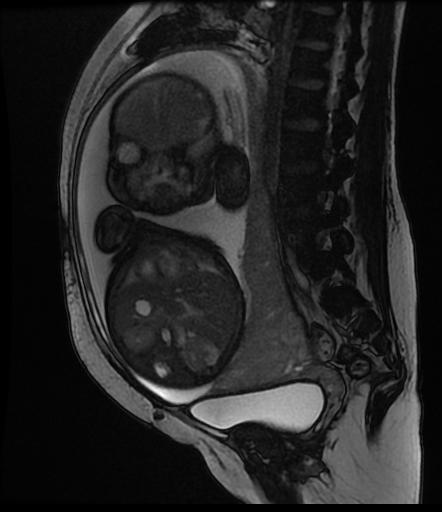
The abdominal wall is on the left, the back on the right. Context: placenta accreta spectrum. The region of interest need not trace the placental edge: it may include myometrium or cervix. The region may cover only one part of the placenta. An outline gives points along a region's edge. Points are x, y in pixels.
MRI of the pelvis in pregnancy, sagittal plane, balanced steady-state free precession.
Position of the placental region of interest: outline 264,107 266,189 278,259 303,319 311,364 289,382 218,397 210,393 234,360 253,307 244,259 254,187 250,126 254,110.
- The region spans about 55% of the picture's height.